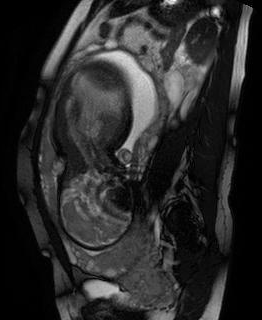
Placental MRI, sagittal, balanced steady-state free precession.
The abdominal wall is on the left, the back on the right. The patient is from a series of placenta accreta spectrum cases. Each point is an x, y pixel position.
Amniotic fluid: (124, 60) and (143, 91).
Paraspinal muscle: (204, 173).
Iliopsoas muscle: (157, 180).
Placenta: (114, 259).
Maternal bladder: (102, 289).